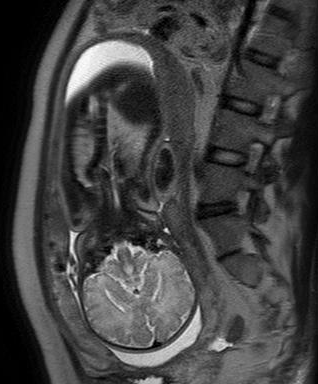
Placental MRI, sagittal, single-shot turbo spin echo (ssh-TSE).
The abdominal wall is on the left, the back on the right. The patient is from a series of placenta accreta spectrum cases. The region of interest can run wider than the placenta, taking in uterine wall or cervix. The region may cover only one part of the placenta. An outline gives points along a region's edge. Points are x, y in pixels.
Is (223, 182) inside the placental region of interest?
No.
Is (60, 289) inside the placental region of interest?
Yes.
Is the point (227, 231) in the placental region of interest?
No, it lies outside the region.
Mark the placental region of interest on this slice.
Placental region of interest: outline 182,197 187,220 218,295 220,324 206,344 160,368 154,370 94,369 83,361 59,319 50,296 49,274 52,272 65,272 69,280 71,295 81,316 85,331 124,364 149,368 170,361 197,341 203,323 201,301 185,253 164,215 170,200 177,205.